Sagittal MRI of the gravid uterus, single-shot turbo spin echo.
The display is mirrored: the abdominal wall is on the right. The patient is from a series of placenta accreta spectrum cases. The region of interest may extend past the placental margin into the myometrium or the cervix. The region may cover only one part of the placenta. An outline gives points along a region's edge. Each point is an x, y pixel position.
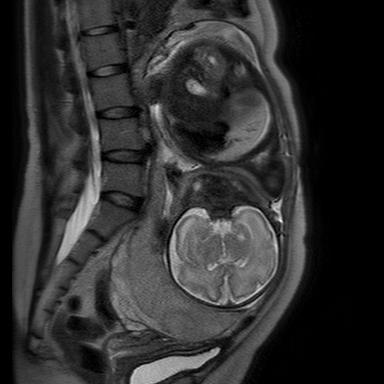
Region of interest for placenta accreta: outline 154,158 150,203 122,236 112,259 109,298 126,329 114,333 104,347 115,361 136,362 176,348 194,350 214,343 236,332 257,308 235,314 207,309 174,287 160,255 165,192.
Measurements: At its thickest the region measures about 35% of its long extent. It fills about 7% of the picture.